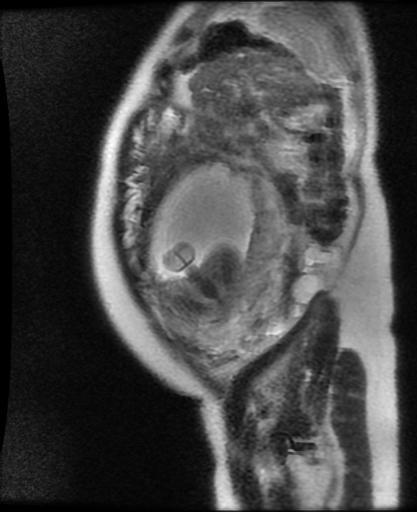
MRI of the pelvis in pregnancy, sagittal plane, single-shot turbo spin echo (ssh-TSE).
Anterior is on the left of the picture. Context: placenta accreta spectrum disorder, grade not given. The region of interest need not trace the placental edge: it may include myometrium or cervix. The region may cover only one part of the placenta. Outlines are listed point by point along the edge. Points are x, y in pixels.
- The placental region of interest fills about 4% of the picture.
Placental region of interest: outline 262,182 269,184 280,202 290,230 289,257 279,300 245,350 225,356 206,356 180,338 156,312 147,287 149,284 165,303 184,315 220,319 230,311 242,294 249,272 249,256 259,212 258,184.